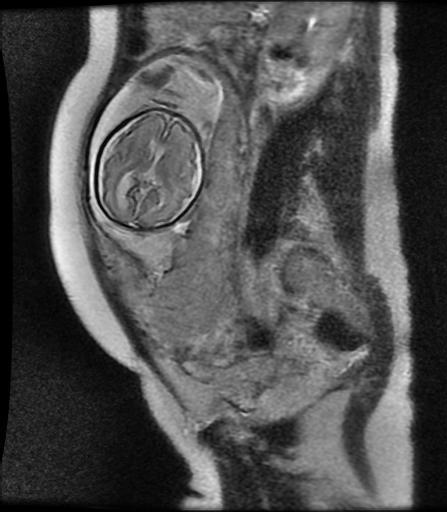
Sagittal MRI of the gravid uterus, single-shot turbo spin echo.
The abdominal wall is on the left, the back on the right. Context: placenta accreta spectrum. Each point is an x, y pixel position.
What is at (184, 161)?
Fetal brain.
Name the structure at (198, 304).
Placenta.
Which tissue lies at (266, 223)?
Iliopsoas muscle.
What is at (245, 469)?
Hip or thigh muscle.